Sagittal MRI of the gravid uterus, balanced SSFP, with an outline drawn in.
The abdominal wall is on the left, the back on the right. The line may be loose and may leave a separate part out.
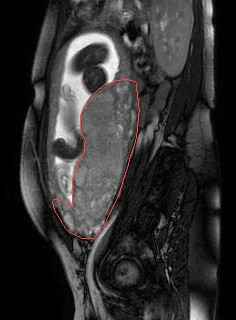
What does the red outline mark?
The region of interest for placenta accreta. At its thickest the region measures about 35% of its long extent.